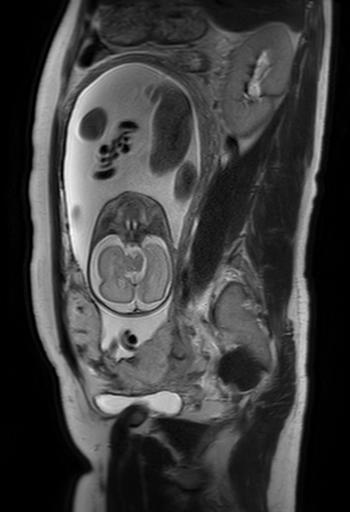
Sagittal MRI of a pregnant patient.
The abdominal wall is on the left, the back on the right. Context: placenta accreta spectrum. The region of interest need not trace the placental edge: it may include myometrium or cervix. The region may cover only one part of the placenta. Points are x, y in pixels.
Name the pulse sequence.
Single-shot turbo spin echo.
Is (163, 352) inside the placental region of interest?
Yes, it lies within the region.
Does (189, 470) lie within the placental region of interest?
No, it lies outside the region.